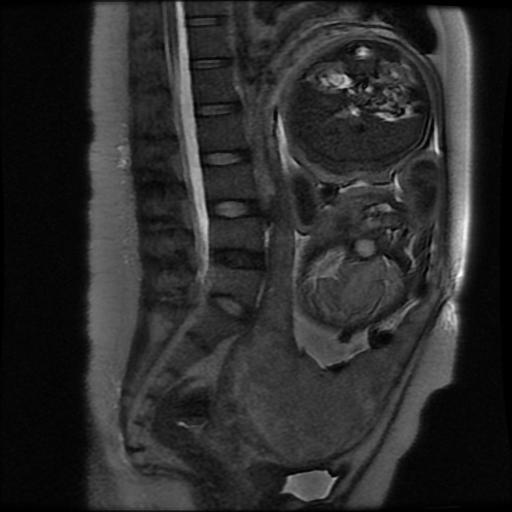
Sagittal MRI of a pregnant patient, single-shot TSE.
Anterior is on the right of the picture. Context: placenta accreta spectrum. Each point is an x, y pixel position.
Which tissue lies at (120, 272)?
Subcutaneous fat.
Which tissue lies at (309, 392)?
Placenta.
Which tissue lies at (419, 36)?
Maternal bowel.
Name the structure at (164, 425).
Rectum or sigmoid colon.
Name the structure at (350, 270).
Fetal brain.